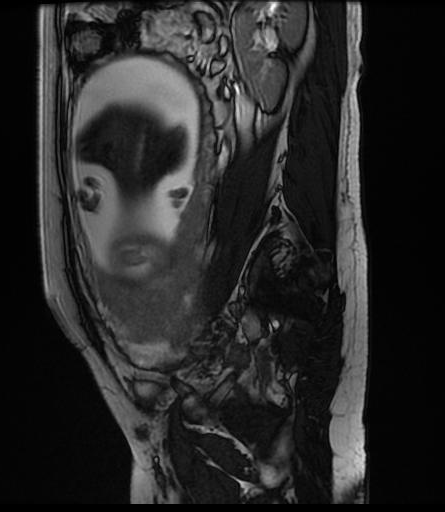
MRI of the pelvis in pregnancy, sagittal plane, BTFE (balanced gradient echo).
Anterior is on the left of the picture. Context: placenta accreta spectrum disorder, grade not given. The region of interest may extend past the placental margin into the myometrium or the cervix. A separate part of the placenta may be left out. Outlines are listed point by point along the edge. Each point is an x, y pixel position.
Placenta accreta region of interest: outline 206,184 209,201 198,280 202,313 186,335 187,354 163,366 136,365 103,322 88,268 122,279 150,276 171,250 194,194.
The region takes up about 5% of the picture's area. It spans about 35% of the picture's height.